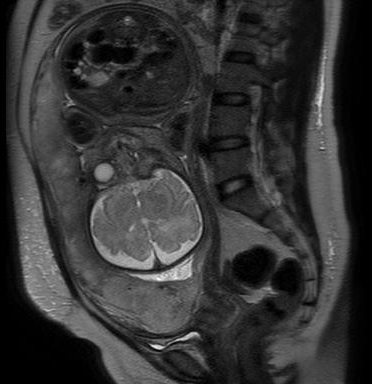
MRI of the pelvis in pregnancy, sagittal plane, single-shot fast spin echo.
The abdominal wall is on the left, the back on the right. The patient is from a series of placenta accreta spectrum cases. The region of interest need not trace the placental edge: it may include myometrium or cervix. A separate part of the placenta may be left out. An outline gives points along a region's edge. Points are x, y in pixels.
Position of the placental region of interest: outline (46, 51) (63, 94) (59, 132) (81, 168) (81, 220) (88, 245) (102, 263) (140, 280) (152, 283) (190, 280) (195, 258) (203, 249) (209, 220) (191, 165) (202, 172) (217, 222) (219, 276) (223, 285) (242, 301) (245, 308) (237, 325) (215, 330) (198, 324) (167, 336) (144, 336) (116, 323) (81, 288) (64, 252) (53, 205) (32, 144) (33, 83).
From top to bottom the region covers roughly 75% of the picture. It takes up about 11% of the picture's area.